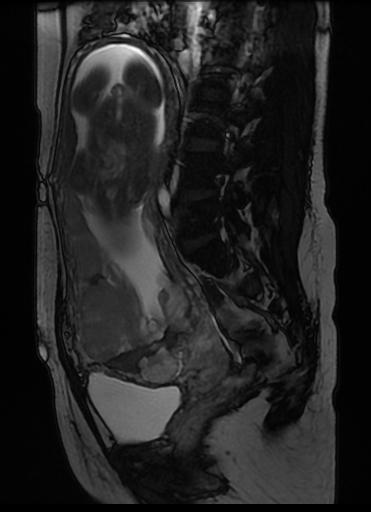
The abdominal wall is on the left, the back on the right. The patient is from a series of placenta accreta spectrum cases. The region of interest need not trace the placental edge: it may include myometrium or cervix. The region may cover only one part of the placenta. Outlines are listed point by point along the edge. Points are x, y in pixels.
Placental MRI, sagittal, two sequences at about the same level.
Image 1, balanced turbo field echo: placenta accreta region of interest, outline 61,190 76,198 85,222 124,271 147,333 160,337 166,319 157,279 165,272 143,197 156,194 176,252 233,363 211,393 190,397 172,386 146,388 95,370 82,380 63,329 66,276 53,196.
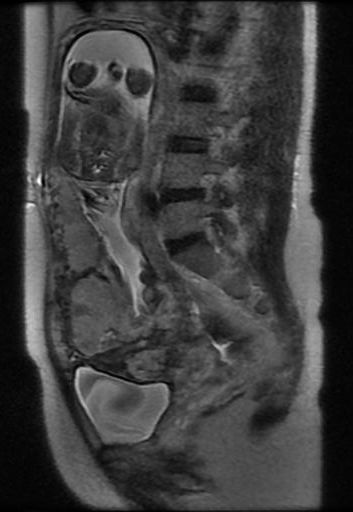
Image 2, single-shot TSE: region of interest, outline 158,112 163,147 153,182 154,220 197,321 216,352 213,375 192,389 180,390 92,367 69,354 54,314 53,249 45,186 57,169 76,191 134,314 143,312 142,275 148,260 123,228 121,211 124,189 143,159 149,124.